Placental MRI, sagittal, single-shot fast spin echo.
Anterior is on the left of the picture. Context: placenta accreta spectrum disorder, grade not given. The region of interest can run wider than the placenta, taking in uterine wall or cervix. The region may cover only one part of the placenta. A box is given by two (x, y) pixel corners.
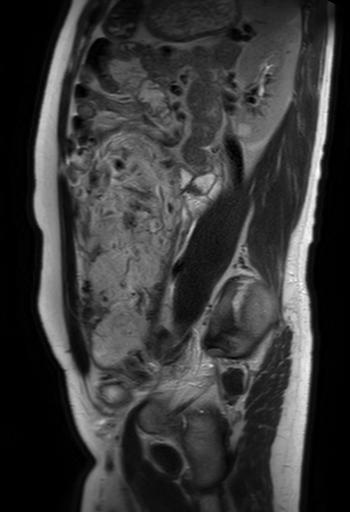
{"region of interest for placenta accreta": "box (78, 134)-(180, 365)"}
At its thickest the region measures about 40% of its long extent. It fills about 10% of the picture.